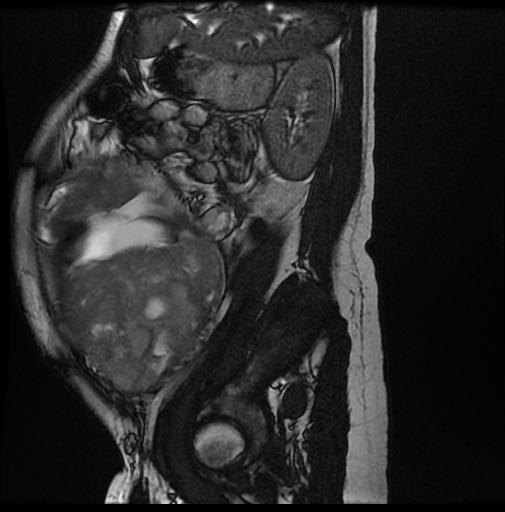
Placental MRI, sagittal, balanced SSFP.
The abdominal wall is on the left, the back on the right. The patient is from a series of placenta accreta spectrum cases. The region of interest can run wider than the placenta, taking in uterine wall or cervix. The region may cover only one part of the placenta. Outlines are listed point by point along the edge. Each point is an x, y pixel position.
At its thickest the placenta accreta region of interest measures about 70% of its long extent.
Placenta accreta region of interest: outline 198,237 216,244 226,284 192,348 166,382 143,393 112,383 74,346 47,283 84,263 113,261 133,246.